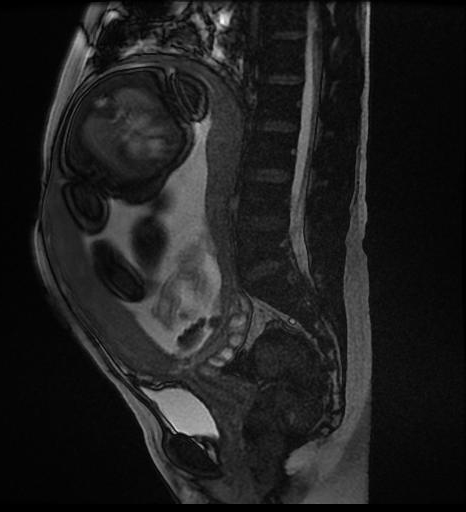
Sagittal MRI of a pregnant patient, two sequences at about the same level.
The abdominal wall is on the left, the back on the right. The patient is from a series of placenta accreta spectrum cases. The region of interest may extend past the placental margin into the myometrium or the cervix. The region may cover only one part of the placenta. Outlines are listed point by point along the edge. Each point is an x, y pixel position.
Image 1, balanced turbo field echo: placenta accreta region of interest, outline 220,85 232,94 241,126 232,229 238,276 250,306 246,333 222,365 229,377 250,385 253,398 241,415 184,383 147,383 122,368 63,295 41,228 45,195 52,182 77,227 85,262 138,332 177,358 192,354 206,342 220,317 221,277 206,203 207,142.
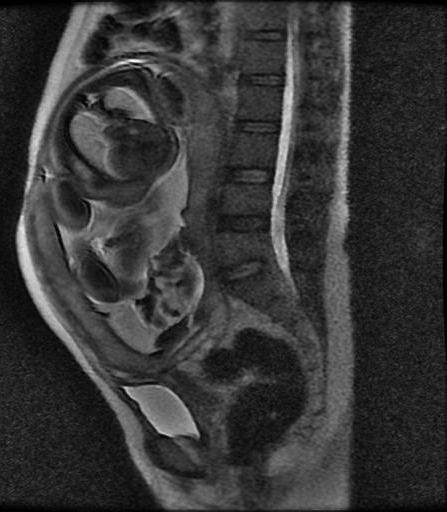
Image 2, single-shot turbo spin echo: region of interest, outline 200,83 219,104 224,134 208,226 211,261 228,304 226,325 200,366 212,384 225,385 231,391 216,409 208,411 165,383 121,378 109,368 60,302 47,278 35,238 40,196 45,197 67,269 77,281 84,301 119,341 132,352 155,355 186,340 197,326 209,284 204,259 186,223 192,185 189,124 195,113.